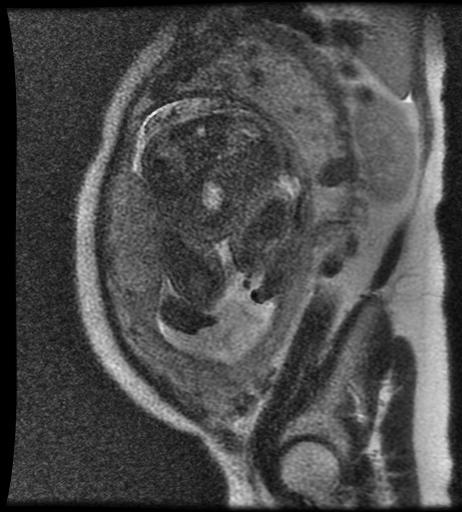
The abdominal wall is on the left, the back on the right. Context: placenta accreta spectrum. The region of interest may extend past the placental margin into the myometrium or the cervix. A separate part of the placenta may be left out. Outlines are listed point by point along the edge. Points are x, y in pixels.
Sagittal MRI of the gravid uterus, single-shot fast spin echo, slices from one side toward the other.
Image 1: region of interest for placenta accreta, outline 122,248 132,248 149,271 153,319 185,355 246,359 265,350 277,333 278,364 258,402 237,416 198,410 139,354 113,294 112,249.
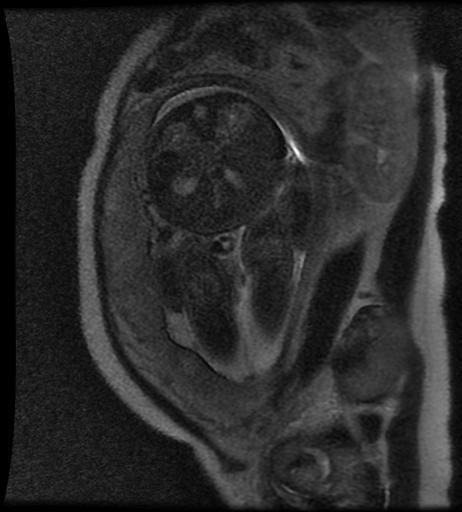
Image 2: region of interest, outline 117,157 145,214 161,330 237,391 279,382 260,411 218,421 190,406 120,326 100,265 102,207.
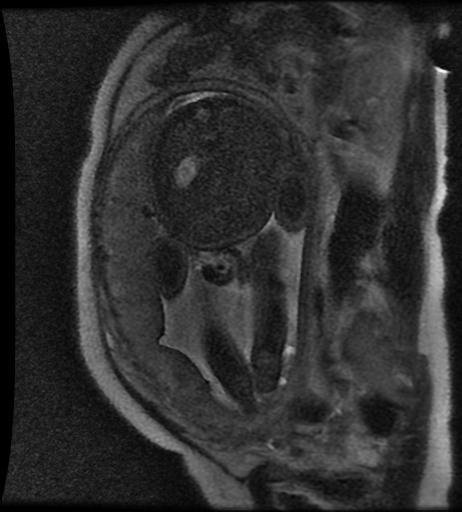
Image 3: region of interest, outline 113,158 145,196 153,215 147,258 159,306 154,336 189,358 203,376 207,396 225,411 279,426 260,433 222,433 183,417 144,381 118,348 103,311 98,254 98,205.
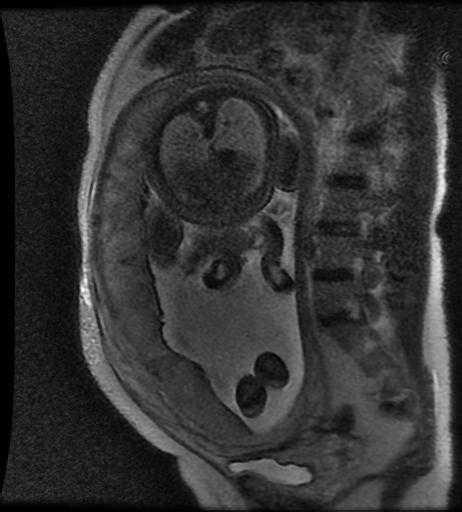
Image 4: region of interest, outline 108,169 129,184 139,210 149,287 163,342 189,358 227,412 277,447 250,453 206,450 165,418 114,346 93,278 97,216.
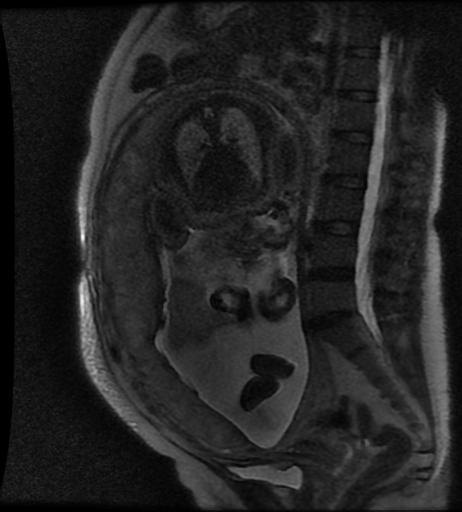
Image 5: region of interest, outline 131,147 136,147 147,177 147,207 164,262 164,291 153,348 203,403 254,446 271,446 292,426 297,412 308,426 325,427 339,435 343,449 332,467 298,459 234,458 205,450 161,419 123,372 107,340 97,303 97,255 105,180 120,154.
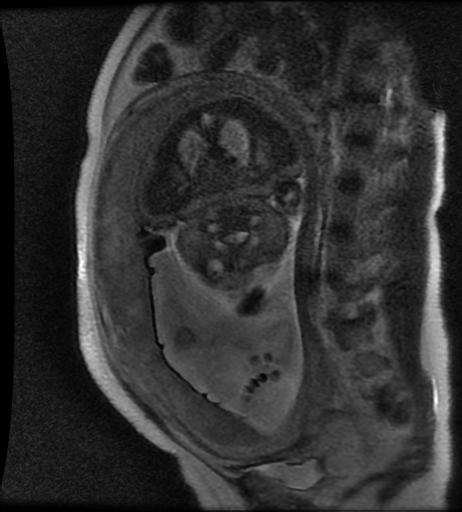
Image 6: region of interest, outline 150,104 131,196 157,347 179,379 277,450 252,456 212,450 147,396 112,350 93,268 95,210 106,166.
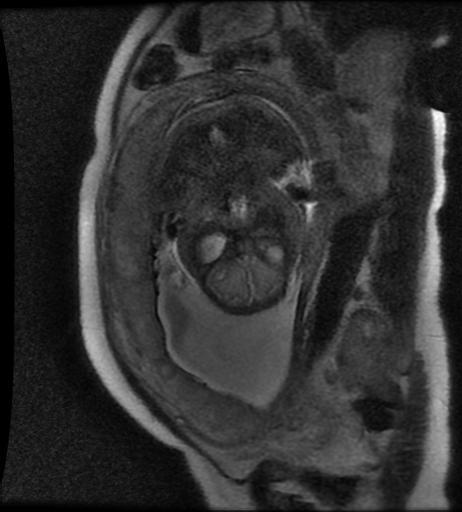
Image 7: region of interest, outline 114,176 145,221 163,345 177,368 272,413 269,426 250,442 219,443 200,430 151,390 122,350 110,312 107,272 106,219.
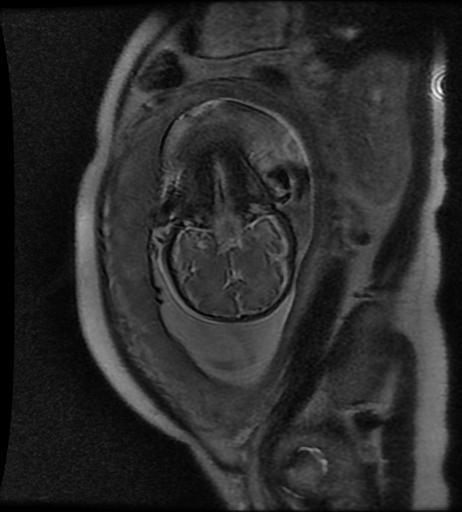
Image 8: region of interest, outline 161,131 156,162 162,188 149,232 154,311 167,341 196,373 227,390 264,396 245,437 200,427 157,389 121,338 107,271 105,199 116,164.
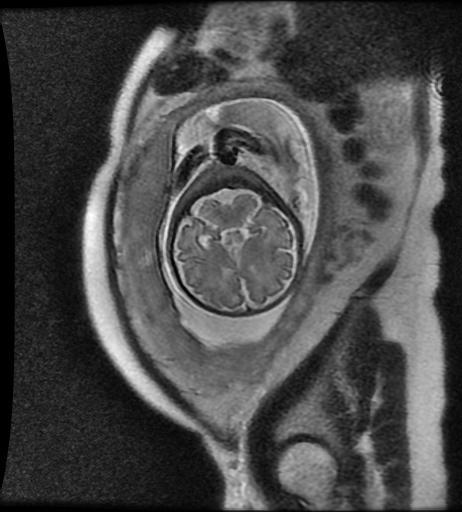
Image 9: region of interest, outline 168,119 168,191 156,236 157,255 181,330 195,348 209,353 226,354 263,342 279,342 255,382 232,392 192,391 165,376 144,344 115,276 112,209 124,170 144,141.
The region is largest on image 5.